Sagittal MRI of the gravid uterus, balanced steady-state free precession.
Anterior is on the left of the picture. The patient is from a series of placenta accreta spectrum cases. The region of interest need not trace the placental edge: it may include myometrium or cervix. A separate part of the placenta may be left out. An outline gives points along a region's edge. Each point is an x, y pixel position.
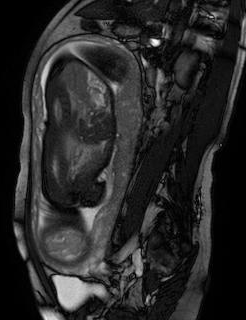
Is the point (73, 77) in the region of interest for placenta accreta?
No, it lies outside the region.
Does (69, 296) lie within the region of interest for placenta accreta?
No, it is outside.
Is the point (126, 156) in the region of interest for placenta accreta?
Yes, it lies within the region.
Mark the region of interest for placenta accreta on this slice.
Region of interest for placenta accreta: outline (110, 42) (120, 42) (131, 53) (138, 66) (141, 117) (133, 172) (105, 249) (103, 267) (96, 276) (83, 276) (78, 274) (90, 257) (95, 215) (113, 194) (113, 164) (119, 147) (120, 93) (129, 74) (130, 61) (121, 52) (109, 48).